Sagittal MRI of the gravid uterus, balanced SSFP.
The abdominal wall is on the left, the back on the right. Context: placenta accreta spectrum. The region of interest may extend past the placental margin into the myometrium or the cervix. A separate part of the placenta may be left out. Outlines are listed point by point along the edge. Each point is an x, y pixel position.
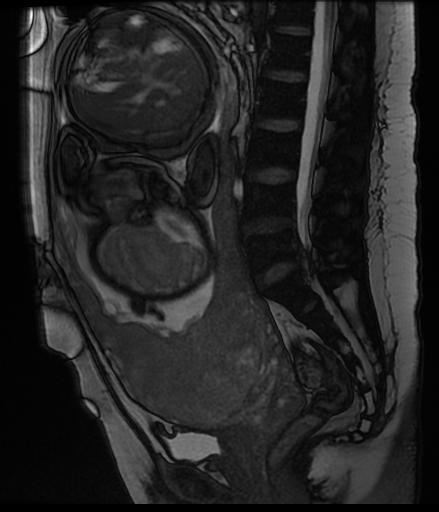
The placental region of interest fills about 11% of the picture.
Placental region of interest: outline 221,144 237,148 232,193 242,253 305,397 287,427 264,446 249,446 175,424 132,398 83,314 52,246 54,223 73,262 111,318 164,334 195,324 207,314 215,296 218,251 213,210 220,182.